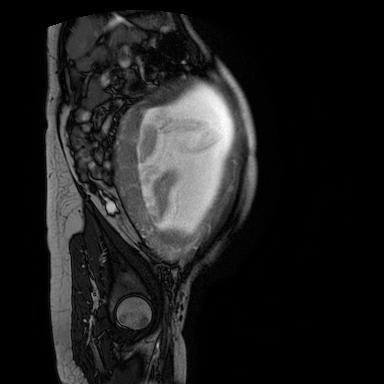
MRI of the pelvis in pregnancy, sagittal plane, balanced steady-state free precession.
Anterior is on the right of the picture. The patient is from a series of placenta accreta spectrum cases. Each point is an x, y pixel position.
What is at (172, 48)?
Maternal bowel.
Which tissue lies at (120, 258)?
Iliopsoas muscle.
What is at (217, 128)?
Amniotic fluid.
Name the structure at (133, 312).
Femoral head.